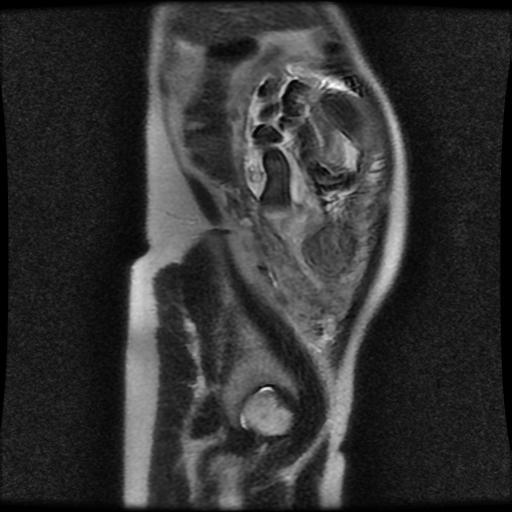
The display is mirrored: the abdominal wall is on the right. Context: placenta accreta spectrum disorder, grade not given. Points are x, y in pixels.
Sagittal MRI of the gravid uterus, single-shot TSE.
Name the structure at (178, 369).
Gluteal muscle.
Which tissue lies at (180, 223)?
Subcutaneous fat.
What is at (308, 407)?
Hip or thigh muscle.
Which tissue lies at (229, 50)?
Maternal liver.